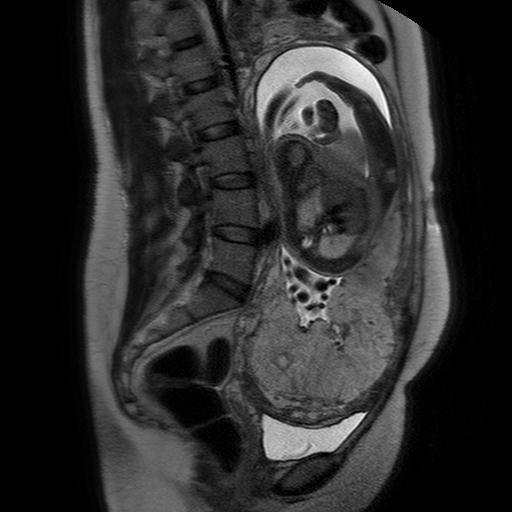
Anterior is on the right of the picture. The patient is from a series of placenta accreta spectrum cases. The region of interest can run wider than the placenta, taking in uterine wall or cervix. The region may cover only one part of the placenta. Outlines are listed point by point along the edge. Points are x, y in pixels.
Placental MRI, sagittal, single-shot TSE.
Position of the region of interest for placenta accreta: outline 403,206 365,261 329,295 328,313 342,325 338,334 323,320 307,331 300,327 286,296 277,243 234,335 228,395 235,415 267,410 293,422 324,422 370,398 397,344 392,292 405,252.
From top to bottom the region covers roughly 40% of the picture. It takes up about 8% of the picture's area.